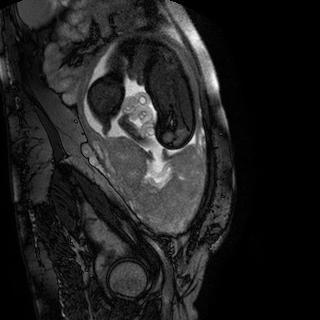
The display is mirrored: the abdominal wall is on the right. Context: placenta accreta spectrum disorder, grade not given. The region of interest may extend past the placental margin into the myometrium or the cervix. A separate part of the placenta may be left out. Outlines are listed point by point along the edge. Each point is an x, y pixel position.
MRI of the pelvis in pregnancy, sagittal plane, balanced steady-state free precession.
Measurements: The placenta accreta region of interest takes up about 6% of the picture's area.
Placenta accreta region of interest: outline (125, 138) (89, 139) (120, 197) (151, 232) (174, 235) (190, 227) (209, 185) (209, 163) (202, 150) (190, 148) (178, 155) (172, 162) (174, 175) (160, 196) (153, 198) (151, 185) (141, 181) (145, 155) (137, 143).